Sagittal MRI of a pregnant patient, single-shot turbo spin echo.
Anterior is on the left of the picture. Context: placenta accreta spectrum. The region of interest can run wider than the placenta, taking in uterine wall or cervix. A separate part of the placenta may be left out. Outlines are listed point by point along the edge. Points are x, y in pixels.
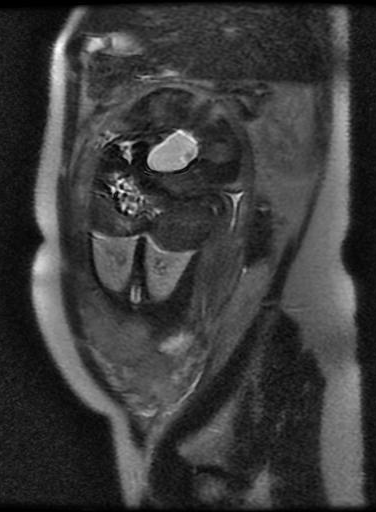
Region of interest for placenta accreta: outline 100,137 80,221 85,291 101,315 130,335 139,349 174,357 206,348 199,374 183,389 177,403 140,406 125,396 101,367 84,336 70,222 82,159 90,143.
- At its thickest the region measures about 20% of its long extent.